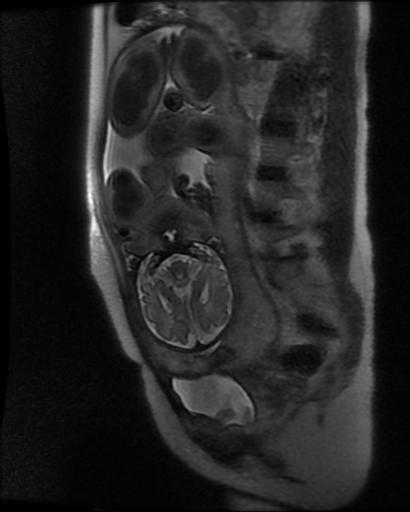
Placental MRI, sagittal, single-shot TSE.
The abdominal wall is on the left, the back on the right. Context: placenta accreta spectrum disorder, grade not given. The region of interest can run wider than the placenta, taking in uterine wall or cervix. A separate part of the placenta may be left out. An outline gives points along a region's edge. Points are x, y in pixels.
Measurements: The placental region of interest fills about 5% of the picture.
Placental region of interest: outline 230,93 245,114 243,151 236,185 241,231 253,268 277,319 265,365 293,372 301,380 296,401 287,400 280,409 271,413 267,413 233,375 224,370 196,376 182,375 164,365 151,352 146,340 172,352 209,355 232,330 240,308 237,267 217,221 218,201 209,172 211,167 230,156 233,141 221,105.